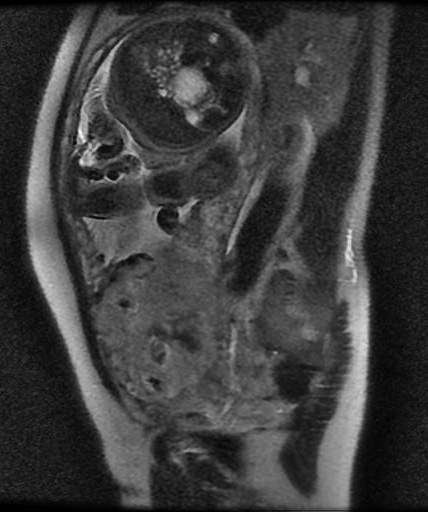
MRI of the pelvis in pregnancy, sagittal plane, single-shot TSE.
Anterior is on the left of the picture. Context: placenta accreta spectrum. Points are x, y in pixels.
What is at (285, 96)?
Maternal kidney.
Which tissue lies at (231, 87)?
Fetal trunk.
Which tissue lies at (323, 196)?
Paraspinal muscle.
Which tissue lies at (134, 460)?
Subcutaneous fat.
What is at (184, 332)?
Placenta.